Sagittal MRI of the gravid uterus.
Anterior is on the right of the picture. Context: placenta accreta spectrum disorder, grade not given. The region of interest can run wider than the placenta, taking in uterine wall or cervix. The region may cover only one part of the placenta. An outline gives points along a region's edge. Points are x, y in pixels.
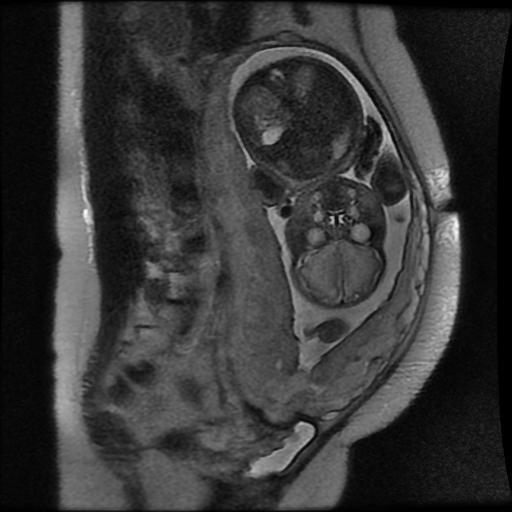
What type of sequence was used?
Single-shot turbo spin echo (ssh-TSE).
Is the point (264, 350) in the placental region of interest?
Yes, it is inside.
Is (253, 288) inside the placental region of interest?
Yes, it is inside.
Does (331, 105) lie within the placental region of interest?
No, it is outside.
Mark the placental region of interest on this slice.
Placental region of interest: outline (217, 73) (204, 115) (202, 171) (218, 231) (217, 339) (227, 413) (206, 432) (202, 446) (212, 459) (233, 465) (249, 464) (285, 442) (294, 417) (337, 414) (373, 378) (413, 320) (428, 253) (421, 206) (392, 297) (310, 372) (294, 337) (274, 234) (249, 192) (226, 126).